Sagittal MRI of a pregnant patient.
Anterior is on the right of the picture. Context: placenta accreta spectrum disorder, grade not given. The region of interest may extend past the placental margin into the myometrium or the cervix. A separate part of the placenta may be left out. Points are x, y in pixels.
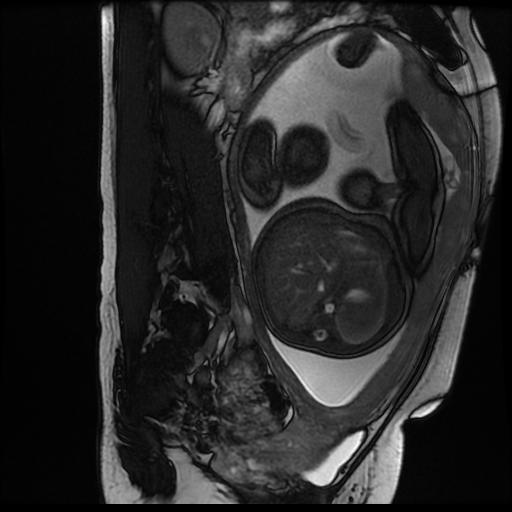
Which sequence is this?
Balanced SSFP.
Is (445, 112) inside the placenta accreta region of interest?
Yes, it lies within the region.
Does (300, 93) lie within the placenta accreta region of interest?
No, it is outside.
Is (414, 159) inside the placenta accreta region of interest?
No, it is outside.